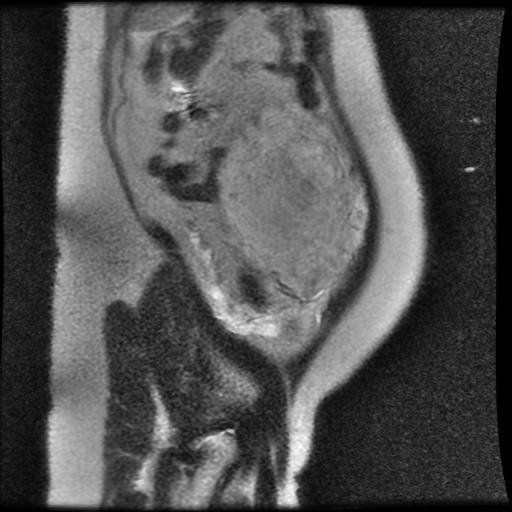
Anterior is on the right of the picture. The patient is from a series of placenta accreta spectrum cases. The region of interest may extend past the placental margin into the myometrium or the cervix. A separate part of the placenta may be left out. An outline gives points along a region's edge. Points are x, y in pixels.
Sagittal MRI of the gravid uterus, single-shot TSE, slices from one side toward the other.
Image 1: placenta accreta region of interest, outline (289, 108) (268, 110) (237, 144) (225, 165) (224, 214) (233, 243) (255, 269) (281, 292) (299, 294) (334, 275) (367, 236) (367, 220) (362, 187) (329, 139) (325, 185) (300, 171) (290, 144) (318, 146) (322, 119).
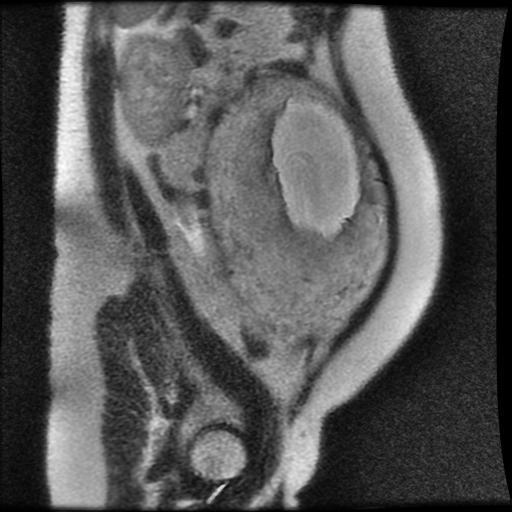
Image 2: region of interest, outline (295, 79) (253, 85) (227, 111) (209, 145) (210, 190) (223, 254) (245, 297) (270, 326) (307, 335) (328, 332) (363, 300) (385, 250) (387, 213) (376, 163) (352, 127) (352, 209) (332, 237) (306, 237) (291, 223) (280, 199) (273, 122) (288, 94) (325, 100).
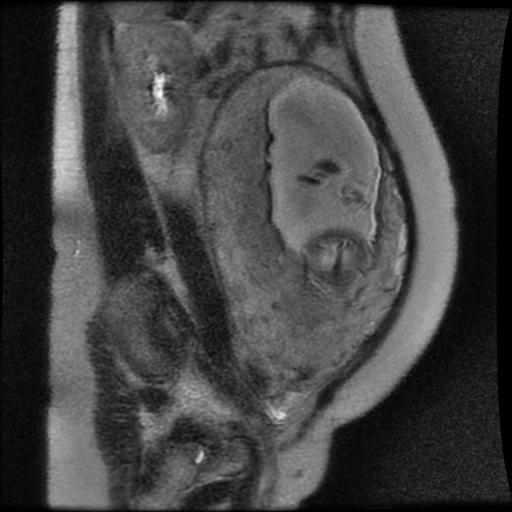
Image 3: region of interest, outline (283, 63) (252, 73) (229, 93) (201, 150) (204, 206) (237, 312) (240, 371) (255, 396) (276, 406) (302, 403) (383, 320) (402, 280) (406, 236) (400, 184) (375, 134) (382, 206) (372, 262) (336, 300) (311, 289) (303, 254) (270, 219) (269, 110) (290, 79) (328, 75) (327, 69).
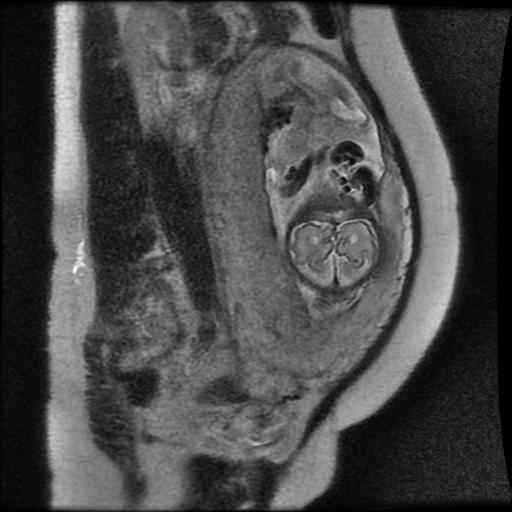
Image 4: region of interest, outline (247, 61) (221, 86) (205, 154) (208, 218) (241, 381) (255, 395) (284, 395) (298, 389) (304, 376) (352, 364) (378, 332) (405, 280) (412, 227) (393, 165) (379, 195) (381, 254) (370, 290) (331, 320) (311, 314) (272, 231).
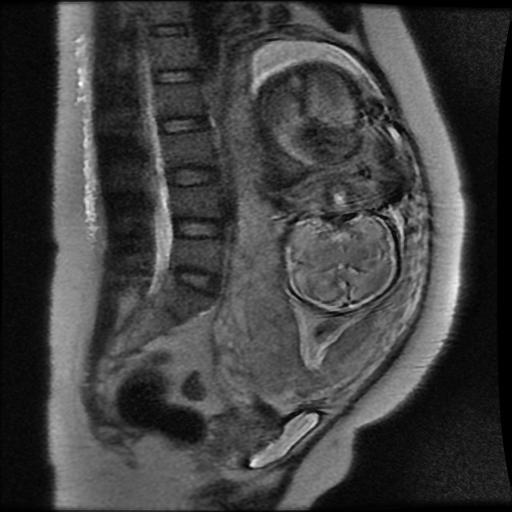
Image 5: region of interest, outline (246, 185) (240, 186) (230, 268) (212, 343) (216, 372) (234, 399) (217, 415) (213, 430) (225, 451) (242, 454) (256, 453) (275, 440) (281, 426) (294, 414) (325, 398) (384, 347) (403, 319) (407, 287) (405, 273) (387, 299) (352, 326) (320, 366) (306, 369) (297, 352) (292, 303) (280, 278) (279, 217) (273, 203).
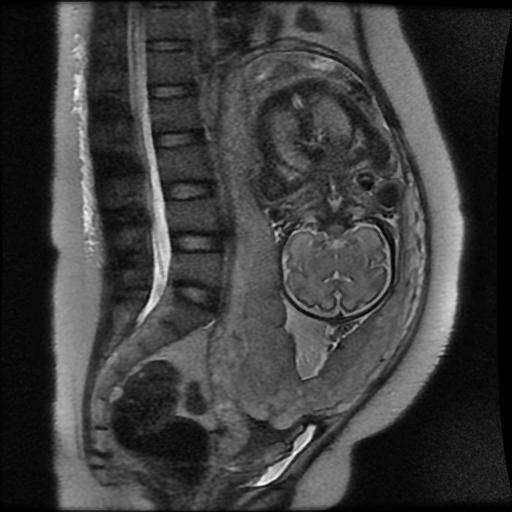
Image 6: region of interest, outline (237, 71) (225, 71) (217, 90) (219, 166) (232, 208) (231, 265) (209, 384) (220, 459) (260, 466) (291, 448) (308, 413) (361, 389) (392, 355) (417, 314) (425, 245) (412, 182) (390, 296) (316, 375) (299, 376) (276, 288) (277, 262) (251, 182).
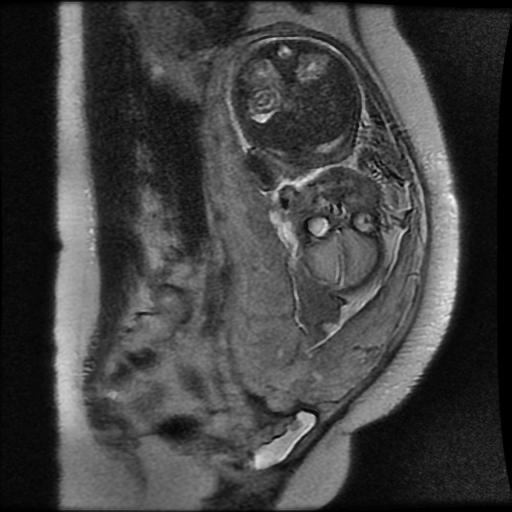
Image 7: region of interest, outline (216, 52) (209, 88) (208, 135) (210, 177) (228, 264) (219, 321) (221, 368) (237, 439) (254, 452) (284, 428) (297, 425) (294, 416) (302, 404) (337, 397) (375, 366) (415, 289) (422, 262) (421, 215) (411, 191) (409, 225) (397, 266) (376, 301) (330, 343) (315, 352) (305, 348) (293, 316) (282, 251) (262, 200) (242, 168) (224, 113).
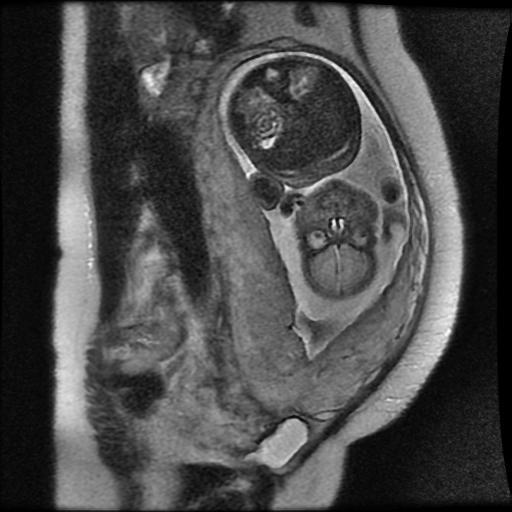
Image 8: region of interest, outline (200, 116) (192, 149) (220, 287) (221, 388) (229, 417) (259, 440) (286, 419) (324, 418) (366, 387) (409, 323) (419, 292) (420, 245) (412, 229) (384, 295) (333, 348) (306, 360) (264, 215) (217, 128).
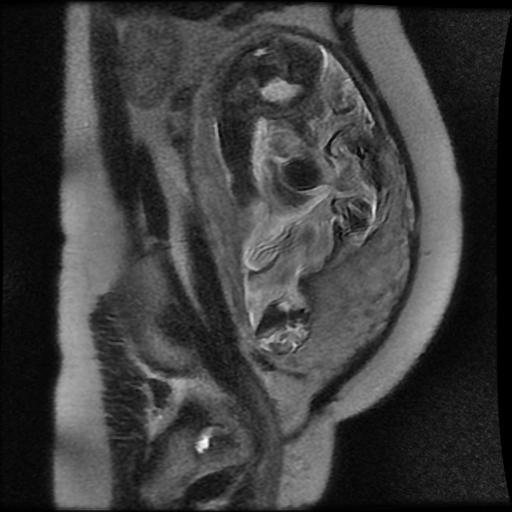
Image 9: region of interest, outline (199, 111) (192, 112) (195, 197) (241, 333) (258, 362) (287, 374) (323, 375) (337, 368) (370, 339) (402, 297) (410, 250) (396, 180) (375, 239) (327, 273) (297, 279) (312, 308) (312, 319) (296, 351) (272, 356) (256, 342) (244, 300) (247, 209) (223, 179) (206, 117).
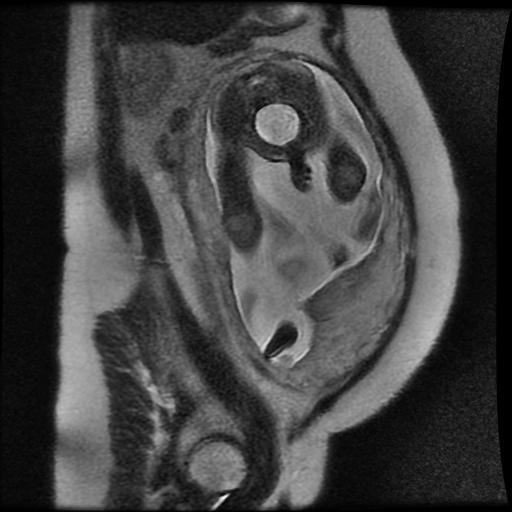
Image 10: region of interest, outline (194, 124) (183, 149) (187, 198) (203, 269) (227, 320) (263, 365) (297, 392) (331, 386) (375, 346) (399, 302) (406, 258) (399, 190) (386, 232) (361, 263) (304, 298) (315, 335) (300, 357) (290, 365) (275, 362) (236, 312) (220, 207).
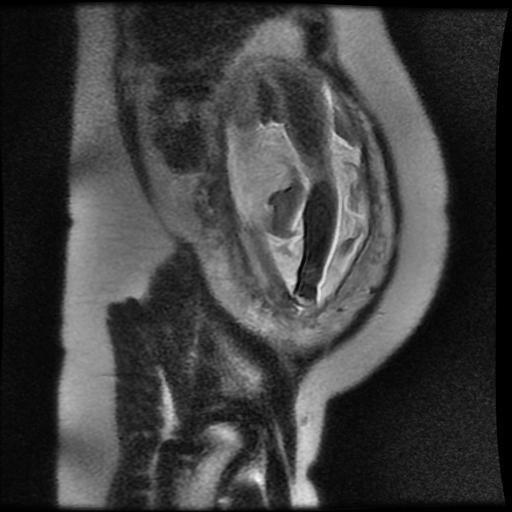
Image 11: region of interest, outline (363, 131) (375, 222) (337, 300) (304, 318) (282, 319) (256, 297) (211, 153) (201, 201) (217, 289) (244, 319) (267, 333) (299, 342) (324, 337) (359, 319) (380, 279) (392, 204) (382, 156).
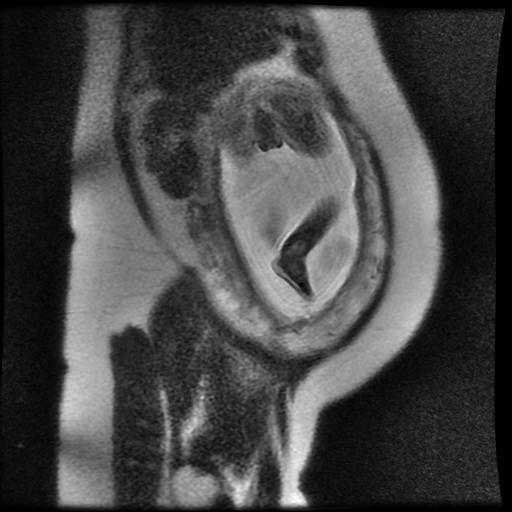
Image 12: region of interest, outline (354, 124) (340, 126) (356, 152) (359, 265) (337, 303) (307, 323) (278, 325) (261, 304) (240, 269) (215, 199) (201, 178) (200, 230) (211, 279) (222, 304) (233, 321) (286, 355) (322, 348) (345, 330) (381, 277) (386, 208) (371, 153).